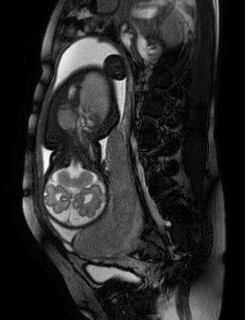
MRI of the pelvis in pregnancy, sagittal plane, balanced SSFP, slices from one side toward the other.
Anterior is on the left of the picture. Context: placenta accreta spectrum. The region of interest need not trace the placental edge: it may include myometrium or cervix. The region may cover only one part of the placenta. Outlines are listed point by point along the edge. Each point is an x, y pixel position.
Image 1: region of interest for placenta accreta, outline (123, 127) (129, 130) (129, 164) (143, 213) (140, 238) (136, 249) (124, 257) (91, 260) (74, 249) (73, 241) (79, 230) (101, 221) (111, 206) (108, 143) (112, 132).
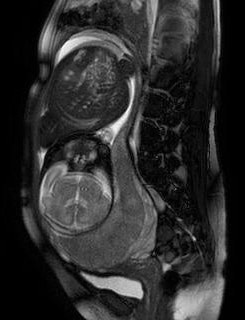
Image 2: region of interest, outline (124, 126) (135, 173) (156, 217) (150, 254) (157, 257) (161, 268) (156, 282) (147, 285) (140, 279) (103, 275) (69, 262) (51, 237) (82, 236) (99, 230) (110, 218) (120, 196) (112, 149).
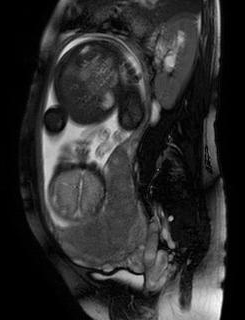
Image 3: region of interest, outline (134, 140) (139, 142) (133, 161) (135, 185) (148, 217) (144, 270) (90, 269) (72, 261) (48, 227) (52, 224) (66, 230) (95, 221) (106, 212) (111, 201) (104, 176) (107, 160) (120, 143).
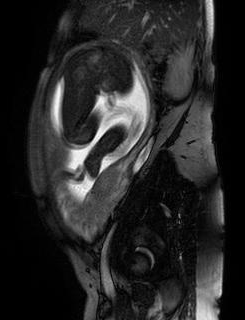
Image 4: region of interest, outline (122, 162) (132, 163) (128, 189) (101, 238) (90, 243) (65, 225) (58, 211) (61, 187) (69, 198) (82, 202) (102, 171).